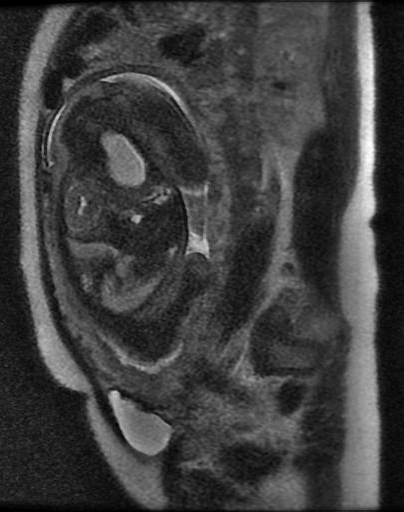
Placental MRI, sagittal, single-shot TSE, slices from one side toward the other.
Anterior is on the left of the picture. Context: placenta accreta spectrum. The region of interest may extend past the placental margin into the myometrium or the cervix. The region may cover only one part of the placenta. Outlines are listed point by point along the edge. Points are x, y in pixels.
Image 1: region of interest for placenta accreta, outline 219,155 229,178 230,237 225,316 216,353 191,382 178,404 150,406 96,373 68,331 51,260 63,256 79,307 119,358 139,374 154,378 173,370 178,366 198,302 208,284 212,262 211,197.
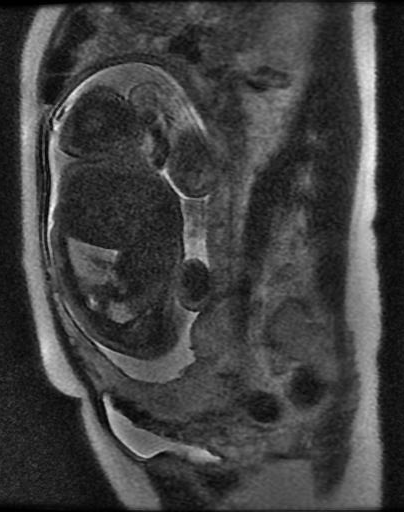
Image 2: region of interest, outline 226,177 243,430 233,439 209,444 157,434 134,425 120,413 115,401 98,388 75,357 58,318 54,289 87,337 126,373 147,382 176,381 193,357 193,325 204,316 211,300 209,240 215,230 211,200.
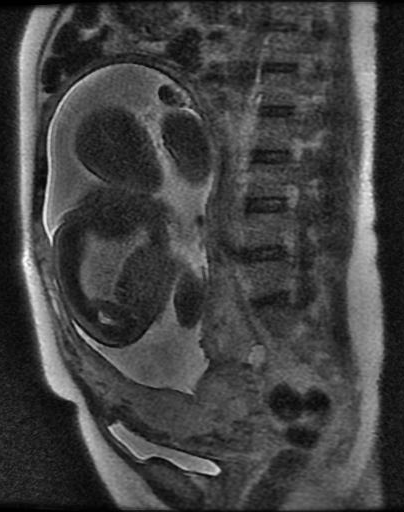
Image 3: region of interest, outline 215,189 230,219 229,262 267,364 266,407 272,426 269,441 223,454 161,444 99,410 80,387 63,343 44,245 53,260 68,315 103,360 148,387 189,394 208,372 209,212.
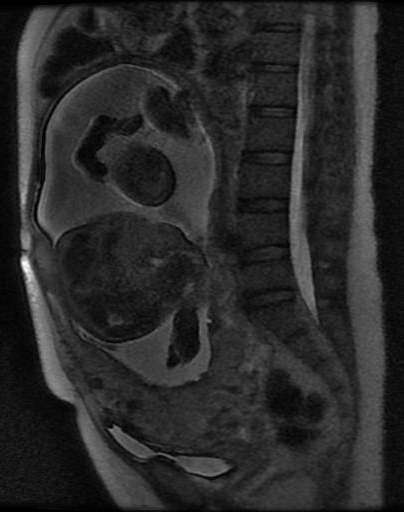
Image 4: region of interest, outline 219,200 227,217 227,253 233,275 269,354 262,406 265,444 253,460 231,460 213,452 162,451 140,442 106,416 77,372 40,280 39,232 49,239 58,287 75,330 127,369 149,379 167,386 194,380 208,364 214,274 211,239.
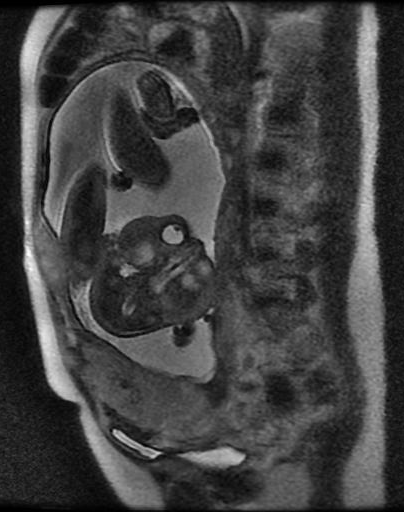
Image 5: region of interest, outline 230,182 247,289 263,327 270,433 255,451 230,442 162,450 126,437 100,408 82,372 73,324 166,377 200,384 221,376 217,232.
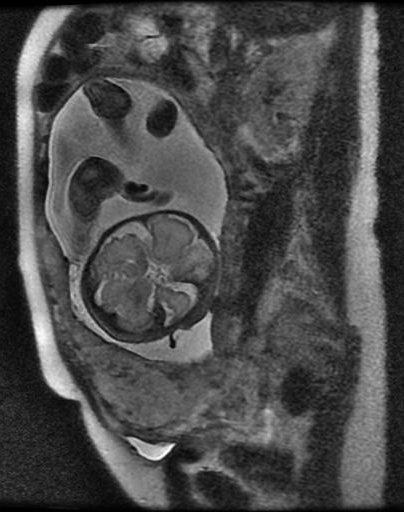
Image 6: region of interest, outline 233,219 238,313 247,343 265,365 272,418 249,436 217,427 161,438 132,433 105,410 73,352 48,271 45,226 66,261 74,313 99,338 157,361 201,364 211,362.
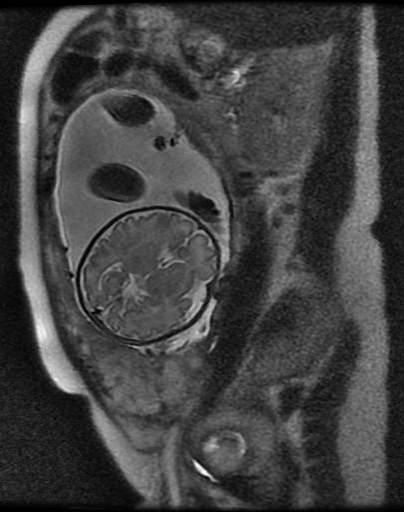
Image 7: region of interest, outline 53,234 61,247 77,310 101,332 135,348 159,368 160,355 182,353 205,338 208,355 202,389 187,414 171,421 150,421 108,399 72,339 48,262.
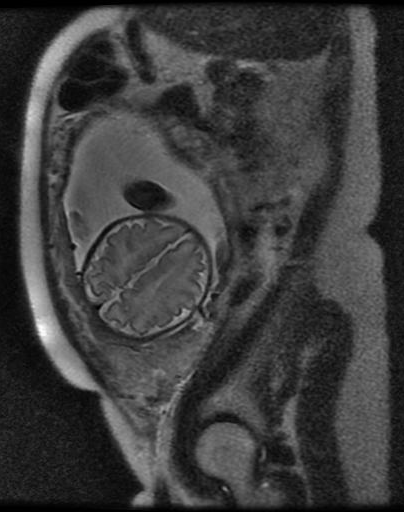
Image 8: region of interest, outline 65,223 80,292 104,330 141,345 193,319 214,322 207,352 167,397 143,401 119,390 91,358 62,289 58,250.